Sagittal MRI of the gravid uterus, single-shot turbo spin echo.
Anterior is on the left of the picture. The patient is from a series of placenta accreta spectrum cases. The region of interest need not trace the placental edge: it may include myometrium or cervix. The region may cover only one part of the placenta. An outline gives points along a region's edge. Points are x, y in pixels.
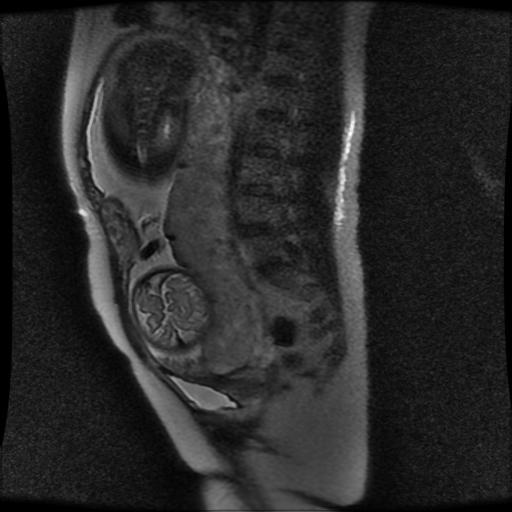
- The placenta accreta region of interest spans about 65% of the picture's height.
- It takes up about 7% of the picture's area.
Placenta accreta region of interest: outline 216,74 235,119 229,192 232,240 259,291 275,356 267,391 257,398 215,389 187,374 204,361 203,348 218,315 209,287 193,265 183,262 164,227 198,102.